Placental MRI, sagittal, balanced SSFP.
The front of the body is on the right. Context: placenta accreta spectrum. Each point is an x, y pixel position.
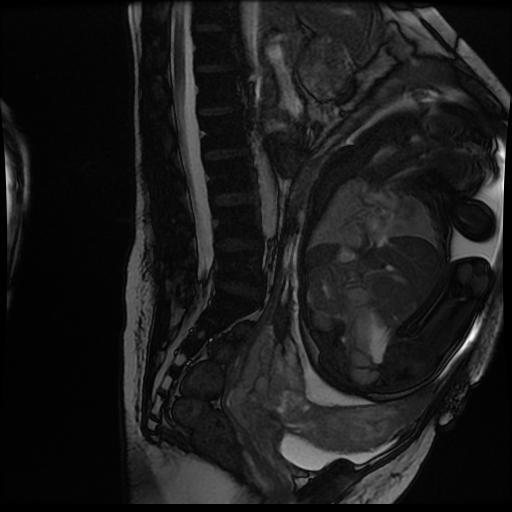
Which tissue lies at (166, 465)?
Subcutaneous fat.
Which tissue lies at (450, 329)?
Fetal limb.
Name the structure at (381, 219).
Fetal trunk.
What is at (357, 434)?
Placenta.
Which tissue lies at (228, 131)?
Maternal vertebral body.